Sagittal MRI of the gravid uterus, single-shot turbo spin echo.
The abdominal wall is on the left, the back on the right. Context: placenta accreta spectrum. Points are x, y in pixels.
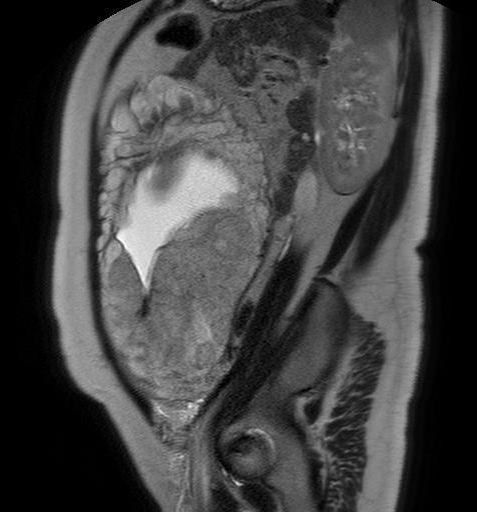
Position of the maternal bowel: (184, 32).
Position of the maternal kidney: (367, 33) and (369, 116).
Position of the paraspinal muscle: (378, 206).
Position of the iliopsoas muscle: (316, 228) and (278, 291).
Position of the placenta: (227, 265).